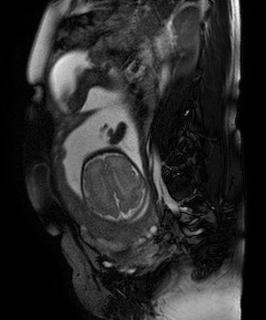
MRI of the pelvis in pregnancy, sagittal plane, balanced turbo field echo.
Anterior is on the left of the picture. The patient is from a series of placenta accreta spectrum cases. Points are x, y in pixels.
Maternal bowel: (70, 24) and (123, 38).
Iliopsoas muscle: (193, 106).
Amniotic fluid: (87, 138).
Fetal brain: (102, 180).
Placenta: (109, 232).
Subcutaneous fat: (212, 300).